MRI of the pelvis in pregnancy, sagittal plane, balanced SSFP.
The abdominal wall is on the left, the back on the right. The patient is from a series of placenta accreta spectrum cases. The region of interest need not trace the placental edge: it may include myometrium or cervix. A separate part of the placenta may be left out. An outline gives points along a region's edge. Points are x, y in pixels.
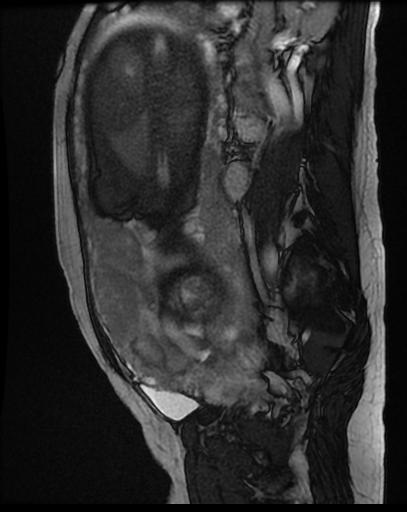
Placental region of interest: outline (209, 146) (220, 193) (235, 206) (262, 305) (260, 390) (228, 402) (194, 399) (131, 378) (94, 304) (82, 201) (82, 195) (137, 237) (162, 308) (185, 333) (206, 338) (232, 290) (200, 231).
The region takes up about 10% of the picture's area.